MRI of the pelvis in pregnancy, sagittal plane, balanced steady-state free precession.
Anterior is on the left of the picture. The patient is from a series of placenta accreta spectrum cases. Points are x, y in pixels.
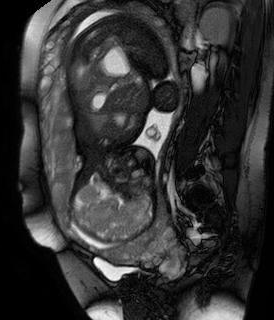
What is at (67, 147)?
Placenta.
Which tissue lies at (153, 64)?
Fetal limb.
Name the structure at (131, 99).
Fetal trunk.
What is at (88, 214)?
Fetal brain.